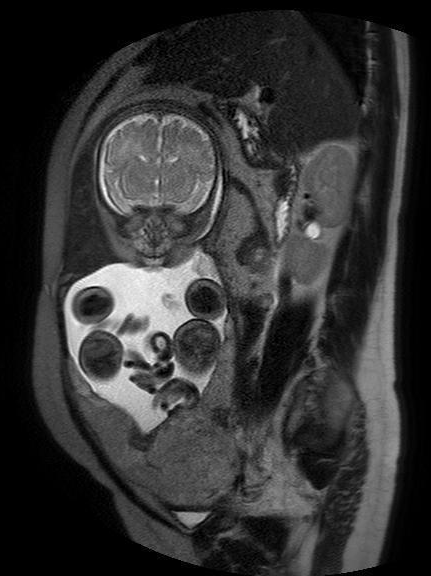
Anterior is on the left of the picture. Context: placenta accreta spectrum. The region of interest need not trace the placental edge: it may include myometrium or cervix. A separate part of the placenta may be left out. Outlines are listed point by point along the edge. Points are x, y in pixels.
Sagittal MRI of a pregnant patient, single-shot TSE.
Position of the placental region of interest: outline (232, 315) (237, 326) (239, 470) (212, 503) (168, 506) (129, 478) (89, 430) (67, 356) (90, 389) (135, 421) (142, 436) (194, 406) (204, 394) (227, 338) (226, 317).
From top to bottom the region covers roughly 35% of the picture.